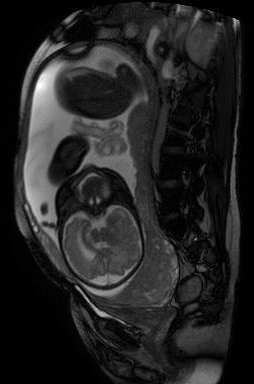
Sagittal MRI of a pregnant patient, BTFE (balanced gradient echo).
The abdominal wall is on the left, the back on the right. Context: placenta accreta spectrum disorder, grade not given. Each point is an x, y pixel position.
Amniotic fluid: (45, 112) and (35, 172).
Umbilical cord: (107, 149).
Maternal vertebral body: (186, 161).
Placenta: (155, 256).
Cervix: (136, 315).
Rectum or sigmoid colon: (191, 338).